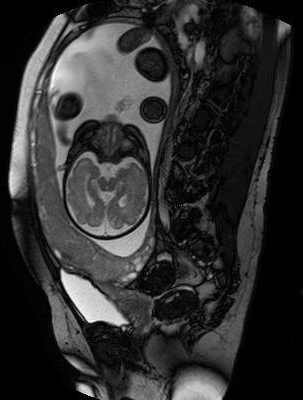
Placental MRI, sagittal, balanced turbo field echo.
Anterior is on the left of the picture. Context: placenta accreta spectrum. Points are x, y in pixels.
Position of the amniotic fluid: (86, 50) and (119, 74).
Position of the paraspinal muscle: (234, 141) and (227, 184).
Position of the fetal brain: (133, 181).
Position of the placenta: (56, 209) and (87, 250).
Position of the maternal bowel: (182, 229).